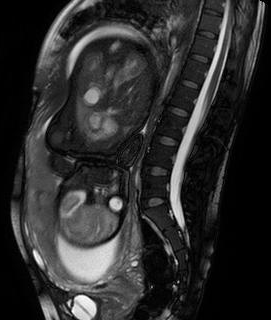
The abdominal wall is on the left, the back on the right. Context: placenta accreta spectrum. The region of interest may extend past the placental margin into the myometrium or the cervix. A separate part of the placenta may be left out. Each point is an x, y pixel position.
Placental MRI, sagittal, balanced SSFP.
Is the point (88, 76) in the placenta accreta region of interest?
No.
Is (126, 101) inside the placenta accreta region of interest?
No, it lies outside the region.
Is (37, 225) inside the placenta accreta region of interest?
Yes, it lies within the region.